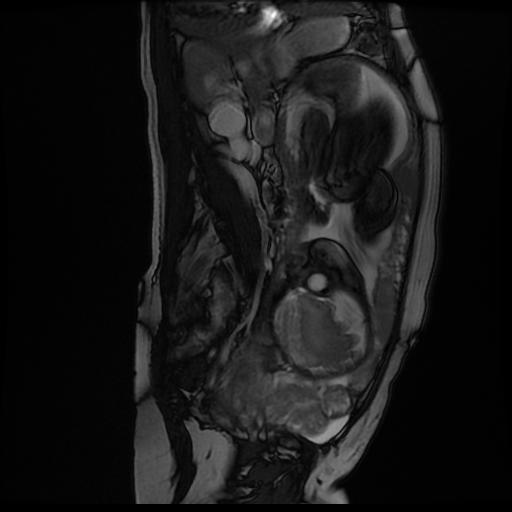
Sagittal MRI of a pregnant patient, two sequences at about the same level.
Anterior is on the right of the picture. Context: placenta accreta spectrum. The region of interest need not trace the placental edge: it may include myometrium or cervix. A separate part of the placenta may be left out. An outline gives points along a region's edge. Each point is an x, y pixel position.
Image 1, balanced SSFP: placental region of interest, outline 389,272 377,281 378,334 373,355 347,385 341,387 307,387 295,382 281,367 267,335 265,310 269,287 247,335 222,370 219,392 212,404 215,416 233,428 263,425 315,436 323,432 330,419 343,417 354,410 376,371 392,330 397,285 394,274.
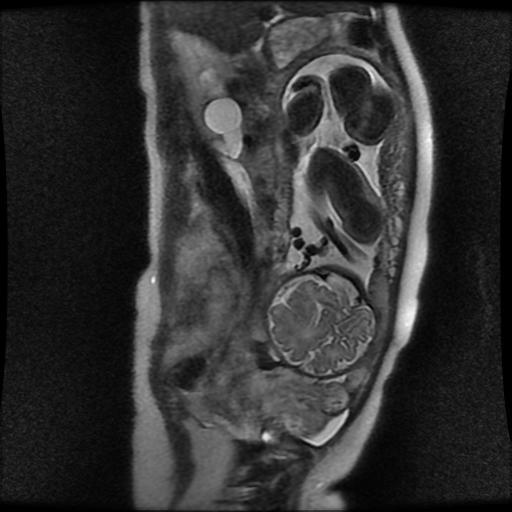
Image 2, single-shot TSE: region of interest, outline 387,238 369,277 378,306 378,334 357,369 340,383 313,381 272,360 263,328 262,300 278,266 278,254 273,255 264,268 257,299 238,323 208,385 223,418 247,431 296,432 311,439 351,402 387,337.